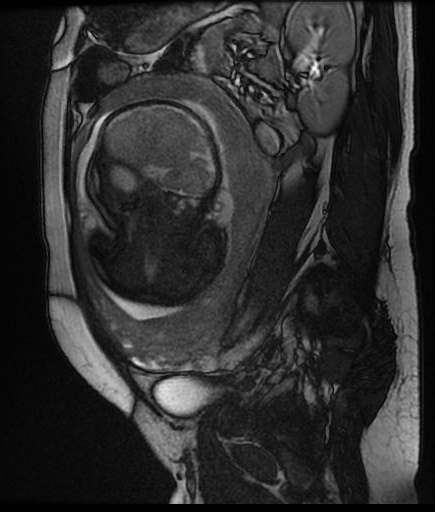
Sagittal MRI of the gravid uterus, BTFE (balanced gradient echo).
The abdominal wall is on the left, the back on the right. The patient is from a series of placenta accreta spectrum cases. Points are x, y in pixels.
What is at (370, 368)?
Gluteal muscle.
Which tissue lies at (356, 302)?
Hip bone.
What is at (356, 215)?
Paraspinal muscle.
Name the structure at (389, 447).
Subcutaneous fat.
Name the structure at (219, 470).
Hip or thigh muscle.